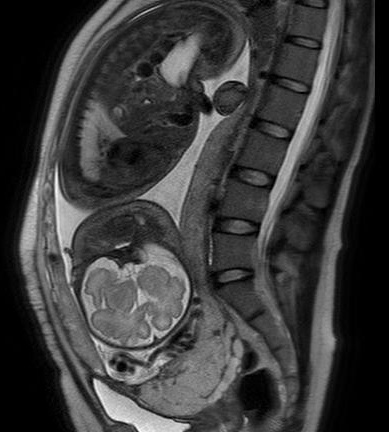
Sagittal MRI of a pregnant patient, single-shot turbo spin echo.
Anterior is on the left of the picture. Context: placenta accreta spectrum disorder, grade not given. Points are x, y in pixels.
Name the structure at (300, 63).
Maternal vertebral body.
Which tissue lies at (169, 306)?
Fetal brain.
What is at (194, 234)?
Placenta.
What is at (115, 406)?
Maternal bladder.
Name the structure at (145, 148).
Fetal trunk.